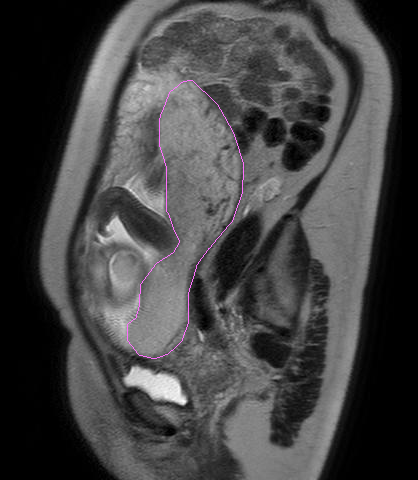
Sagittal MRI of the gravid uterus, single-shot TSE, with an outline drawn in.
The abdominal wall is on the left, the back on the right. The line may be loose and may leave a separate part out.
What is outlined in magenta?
The region of interest for placenta accreta. From top to bottom the region covers roughly 55% of the picture. It fills about 7% of the picture.